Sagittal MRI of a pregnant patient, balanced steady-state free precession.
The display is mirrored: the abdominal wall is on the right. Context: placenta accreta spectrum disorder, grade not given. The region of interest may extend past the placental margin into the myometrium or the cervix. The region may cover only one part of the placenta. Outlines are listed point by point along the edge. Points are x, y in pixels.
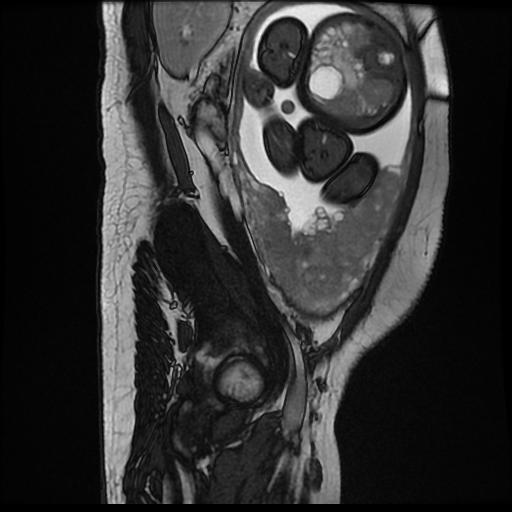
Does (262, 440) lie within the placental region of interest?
No, it is outside.
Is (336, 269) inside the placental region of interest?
Yes.
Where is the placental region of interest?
Placental region of interest: outline (238, 162) (247, 226) (285, 301) (302, 312) (329, 316) (361, 291) (397, 210) (402, 180) (383, 169) (372, 188) (343, 218) (292, 238) (281, 195) (268, 184) (256, 182).